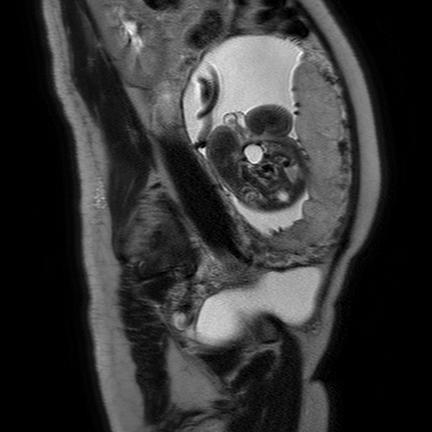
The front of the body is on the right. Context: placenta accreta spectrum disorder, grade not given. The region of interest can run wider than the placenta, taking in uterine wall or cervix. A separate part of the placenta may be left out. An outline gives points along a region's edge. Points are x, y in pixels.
Sagittal MRI of a pregnant patient, single-shot turbo spin echo (ssh-TSE).
Position of the placental region of interest: outline (313, 51) (294, 75) (299, 141) (312, 163) (312, 199) (303, 220) (291, 229) (275, 237) (243, 234) (266, 267) (292, 267) (323, 256) (350, 198) (348, 111) (329, 62).
- The region spans about 50% of the picture's height.